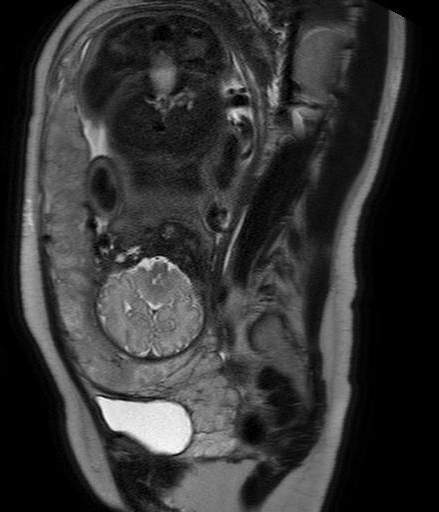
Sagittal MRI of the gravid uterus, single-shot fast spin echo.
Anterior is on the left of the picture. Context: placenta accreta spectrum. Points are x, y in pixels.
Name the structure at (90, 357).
Placenta.
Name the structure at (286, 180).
Iliopsoas muscle.
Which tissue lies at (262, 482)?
Rectum or sigmoid colon.
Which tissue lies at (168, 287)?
Fetal brain.
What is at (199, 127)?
Fetal trunk.